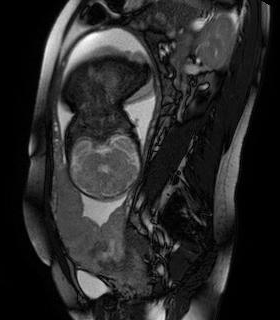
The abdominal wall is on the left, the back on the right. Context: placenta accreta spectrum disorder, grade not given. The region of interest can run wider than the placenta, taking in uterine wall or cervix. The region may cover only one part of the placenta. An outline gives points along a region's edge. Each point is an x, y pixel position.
MRI of the pelvis in pregnancy, sagittal plane, BTFE (balanced gradient echo).
From top to bottom the placenta accreta region of interest covers roughly 45% of the picture. At its thickest the region measures about 30% of its long extent.
Position of the placenta accreta region of interest: outline 57,143 62,171 80,197 82,216 101,226 116,210 129,204 123,229 129,245 145,265 141,284 122,283 82,268 57,234 50,197.